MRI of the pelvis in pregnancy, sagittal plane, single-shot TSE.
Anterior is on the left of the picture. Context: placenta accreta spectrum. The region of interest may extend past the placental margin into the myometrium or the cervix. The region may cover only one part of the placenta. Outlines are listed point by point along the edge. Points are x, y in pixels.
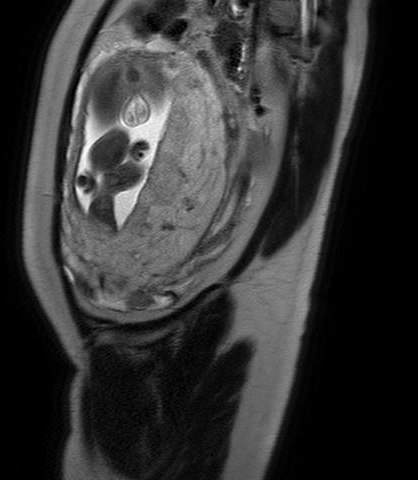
From top to bottom the placental region of interest covers roughly 50% of the picture. It is at most about 30% as thick as it is long.
Position of the placental region of interest: outline (195, 51) (212, 76) (223, 115) (226, 174) (218, 208) (189, 255) (161, 280) (139, 292) (122, 289) (93, 271) (96, 251) (122, 231) (155, 168) (181, 68).